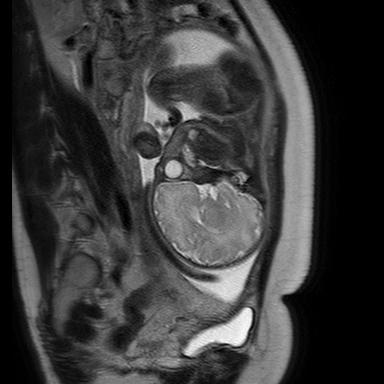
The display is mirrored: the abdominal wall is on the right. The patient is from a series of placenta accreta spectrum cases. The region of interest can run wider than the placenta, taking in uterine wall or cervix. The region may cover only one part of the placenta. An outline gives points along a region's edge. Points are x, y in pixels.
MRI of the pelvis in pregnancy, sagittal plane, single-shot fast spin echo.
The placental region of interest spans about 30% of the picture's height.
Position of the placental region of interest: outline 139,200 133,201 136,227 145,259 175,311 202,319 226,317 233,312 235,308 204,295 188,285 168,262 145,224.